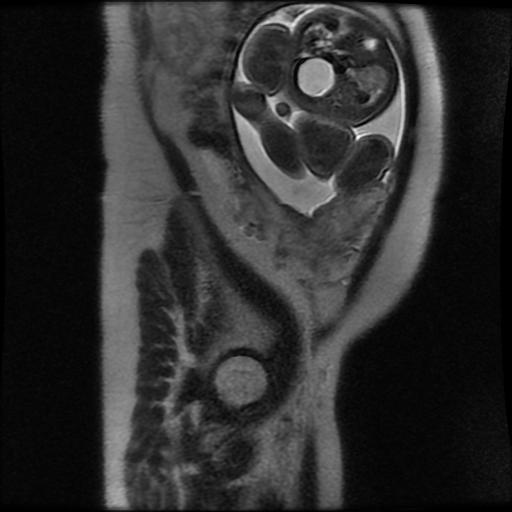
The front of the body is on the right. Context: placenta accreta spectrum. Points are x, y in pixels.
Sagittal MRI of a pregnant patient, single-shot fast spin echo.
Fetal limb: (327, 153).
Subcutaneous fat: (126, 213).
Placenta: (314, 262).
Iliopsoas muscle: (253, 290).
Gluteal muscle: (158, 329).
Hip or thigh muscle: (239, 453).